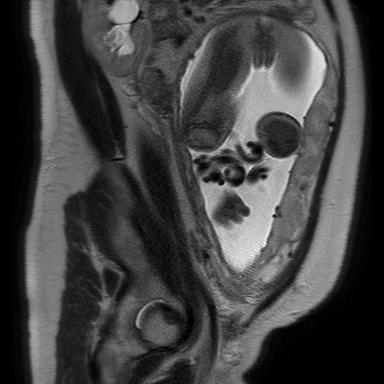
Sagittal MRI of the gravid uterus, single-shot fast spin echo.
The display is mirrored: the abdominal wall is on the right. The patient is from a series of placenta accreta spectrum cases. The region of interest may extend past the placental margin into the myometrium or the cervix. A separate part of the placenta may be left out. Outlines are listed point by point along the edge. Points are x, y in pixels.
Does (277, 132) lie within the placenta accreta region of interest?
No, it lies outside the region.
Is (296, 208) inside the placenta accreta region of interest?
Yes, it is inside.
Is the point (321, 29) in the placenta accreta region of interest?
No.
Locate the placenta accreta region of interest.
Placenta accreta region of interest: outline 329,62 327,77 306,118 304,144 283,202 268,238 245,276 267,281 277,278 286,272 301,244 313,189 339,105 340,82.